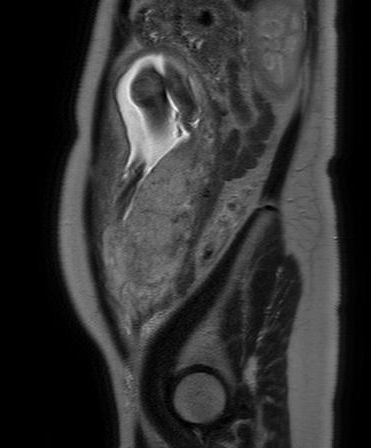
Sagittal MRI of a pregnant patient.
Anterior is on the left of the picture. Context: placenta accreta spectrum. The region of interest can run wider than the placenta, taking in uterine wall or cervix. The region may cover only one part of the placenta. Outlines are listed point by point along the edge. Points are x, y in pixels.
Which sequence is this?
Single-shot fast spin echo.
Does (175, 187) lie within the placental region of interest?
Yes, it lies within the region.
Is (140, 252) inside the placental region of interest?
Yes, it is inside.
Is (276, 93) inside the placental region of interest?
No.
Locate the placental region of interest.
Placental region of interest: outline (199, 135) (214, 135) (215, 172) (176, 287) (159, 312) (130, 320) (104, 285) (99, 242) (107, 227) (122, 229) (158, 161).